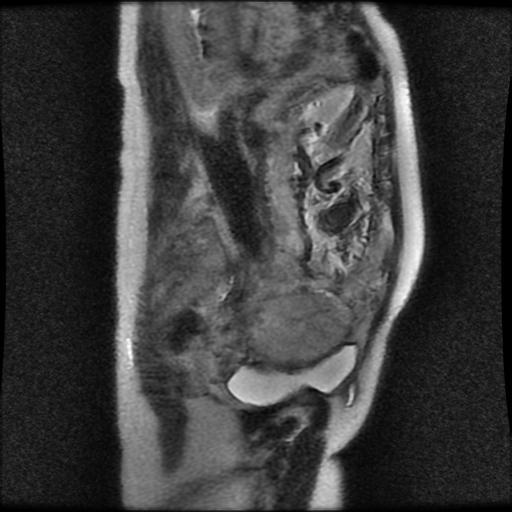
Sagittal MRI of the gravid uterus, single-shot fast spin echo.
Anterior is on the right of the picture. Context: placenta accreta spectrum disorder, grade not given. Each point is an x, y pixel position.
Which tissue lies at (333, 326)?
Placenta.
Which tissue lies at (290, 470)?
Hip or thigh muscle.
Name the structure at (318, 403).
Pubic bone.
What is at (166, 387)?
Gluteal muscle.
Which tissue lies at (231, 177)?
Iliopsoas muscle.